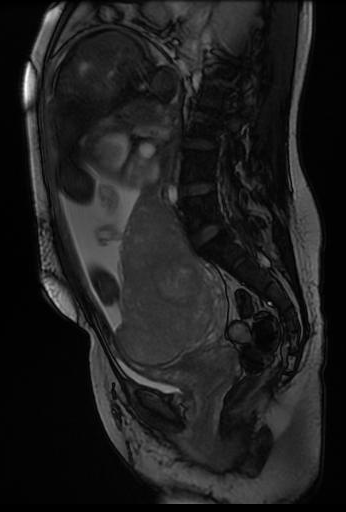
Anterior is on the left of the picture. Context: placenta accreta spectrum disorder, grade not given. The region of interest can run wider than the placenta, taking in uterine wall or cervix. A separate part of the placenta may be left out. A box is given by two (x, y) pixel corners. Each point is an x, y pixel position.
MRI of the pelvis in pregnancy, sagittal plane.
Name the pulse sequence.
Balanced steady-state free precession.
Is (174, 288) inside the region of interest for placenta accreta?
Yes, it is inside.
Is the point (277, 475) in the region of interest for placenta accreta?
No, it lies outside the region.
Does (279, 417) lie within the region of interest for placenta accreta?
No, it is outside.
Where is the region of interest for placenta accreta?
Region of interest for placenta accreta: box (115, 179)-(239, 396).